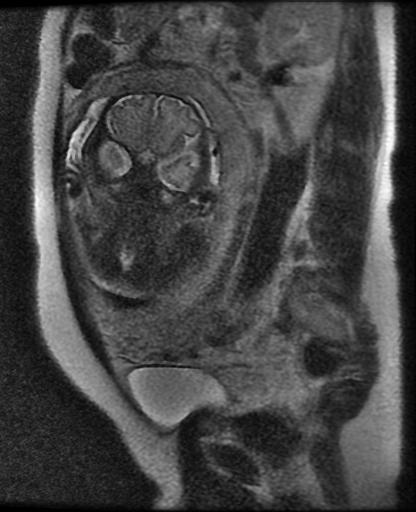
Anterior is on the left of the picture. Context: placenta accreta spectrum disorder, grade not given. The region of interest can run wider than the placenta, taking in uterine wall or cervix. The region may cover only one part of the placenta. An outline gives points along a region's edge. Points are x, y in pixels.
Sagittal MRI of a pregnant patient, single-shot turbo spin echo.
The placenta accreta region of interest takes up about 7% of the picture's area.
Placenta accreta region of interest: outline 129,62 206,70 249,128 257,164 251,209 203,340 192,356 171,362 128,357 126,345 141,323 205,258 219,188 221,148 217,127 204,104 176,90 132,89 70,105 99,71.